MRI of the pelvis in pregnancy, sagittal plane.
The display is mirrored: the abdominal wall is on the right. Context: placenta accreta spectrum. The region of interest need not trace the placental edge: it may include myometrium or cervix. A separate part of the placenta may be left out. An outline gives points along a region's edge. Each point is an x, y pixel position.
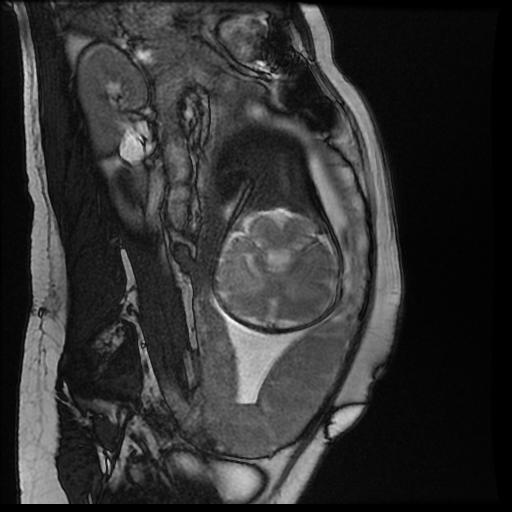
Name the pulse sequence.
BTFE (balanced gradient echo).
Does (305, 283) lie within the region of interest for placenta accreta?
No.
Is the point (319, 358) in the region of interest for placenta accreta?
Yes, it lies within the region.
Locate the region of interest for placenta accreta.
Region of interest for placenta accreta: outline (354, 297) (343, 310) (289, 348) (250, 407) (234, 403) (231, 339) (218, 311) (199, 303) (195, 319) (201, 388) (190, 407) (185, 436) (200, 447) (240, 457) (264, 457) (305, 436) (352, 352) (360, 324) (360, 305).